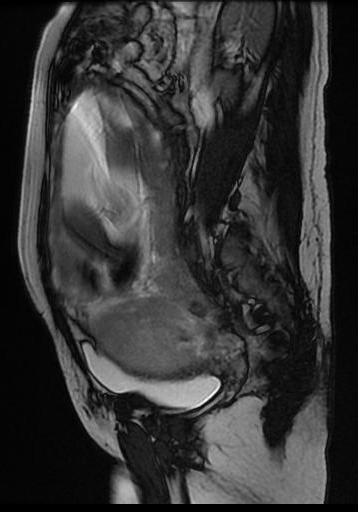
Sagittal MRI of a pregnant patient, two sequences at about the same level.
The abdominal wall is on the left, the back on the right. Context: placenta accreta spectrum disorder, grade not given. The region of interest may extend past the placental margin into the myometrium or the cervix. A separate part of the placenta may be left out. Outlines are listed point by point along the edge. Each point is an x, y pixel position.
Image 1, balanced SSFP: placenta accreta region of interest, outline (135, 101) (169, 143) (177, 166) (176, 239) (184, 265) (247, 351) (243, 366) (221, 378) (207, 370) (184, 383) (129, 378) (98, 355) (52, 283) (49, 216) (56, 196) (64, 245) (98, 293) (136, 295) (153, 278) (132, 134).
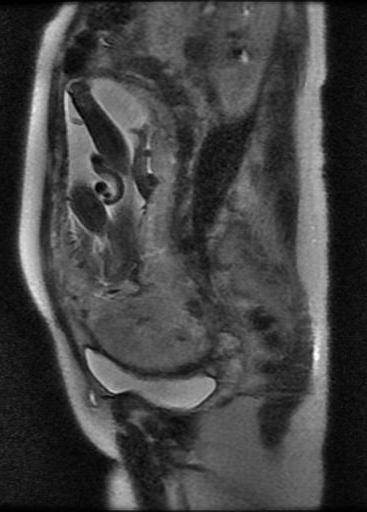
Image 2, single-shot turbo spin echo (ssh-TSE): region of interest, outline (166, 112) (179, 130) (173, 184) (175, 234) (183, 259) (208, 301) (214, 345) (205, 366) (195, 374) (146, 377) (133, 374) (99, 352) (73, 318) (50, 278) (48, 228) (56, 149) (64, 120) (65, 207) (72, 245) (80, 263) (106, 291) (138, 289) (142, 210) (158, 175) (150, 151) (156, 126).